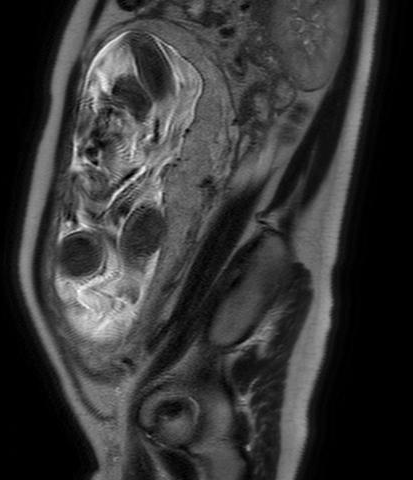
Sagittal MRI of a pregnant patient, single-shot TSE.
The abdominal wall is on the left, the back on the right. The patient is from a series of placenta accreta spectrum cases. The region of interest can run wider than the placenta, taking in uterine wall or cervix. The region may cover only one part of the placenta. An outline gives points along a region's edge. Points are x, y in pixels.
Position of the placenta accreta region of interest: outline (143, 16) (175, 24) (217, 59) (239, 140) (224, 190) (194, 230) (178, 281) (150, 325) (135, 338) (132, 333) (161, 250) (166, 175) (180, 156) (207, 85) (195, 65) (145, 29) (125, 29) (103, 41) (123, 22).
The region fills about 6% of the picture. From top to bottom the region covers roughly 65% of the picture.